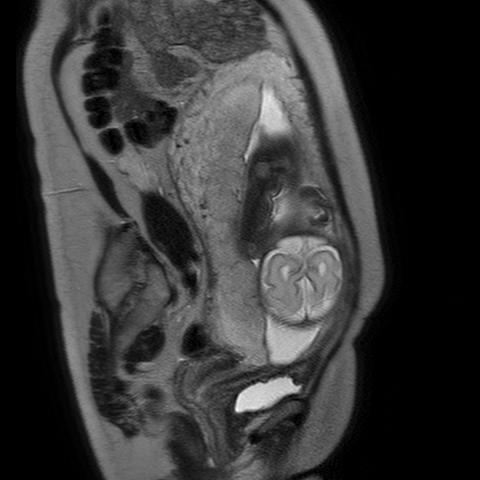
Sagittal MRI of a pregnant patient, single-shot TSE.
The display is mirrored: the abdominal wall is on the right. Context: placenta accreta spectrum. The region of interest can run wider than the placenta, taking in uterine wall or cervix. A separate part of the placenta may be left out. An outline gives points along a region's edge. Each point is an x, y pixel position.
Position of the placenta accreta region of interest: outline 247,55 203,81 181,109 167,155 174,185 204,244 207,327 223,352 192,355 181,365 175,384 182,405 198,409 274,372 267,365 254,266 233,246 241,151 260,91 260,66.
- From top to bottom the region covers roughly 75% of the picture.